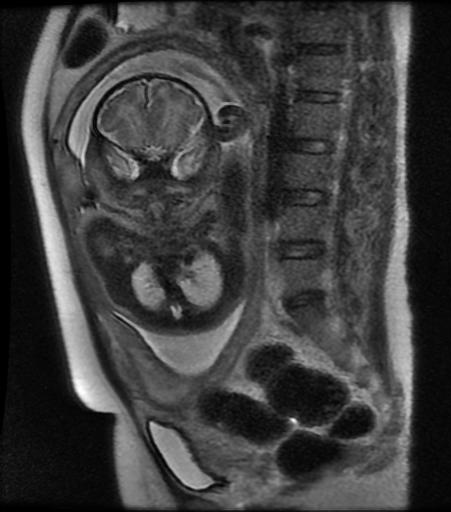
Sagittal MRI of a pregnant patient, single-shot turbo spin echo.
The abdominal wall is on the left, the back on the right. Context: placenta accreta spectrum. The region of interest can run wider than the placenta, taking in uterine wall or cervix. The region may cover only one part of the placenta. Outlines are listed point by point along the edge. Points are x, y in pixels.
- The placenta accreta region of interest takes up about 3% of the picture's area.
- At its thickest the region measures about 10% of its long extent.
Position of the placenta accreta region of interest: outline (54, 138) (61, 141) (79, 164) (82, 200) (76, 215) (76, 230) (90, 285) (112, 315) (137, 331) (139, 341) (161, 367) (186, 377) (210, 376) (191, 405) (176, 408) (153, 404) (113, 354) (91, 310) (74, 261) (50, 168).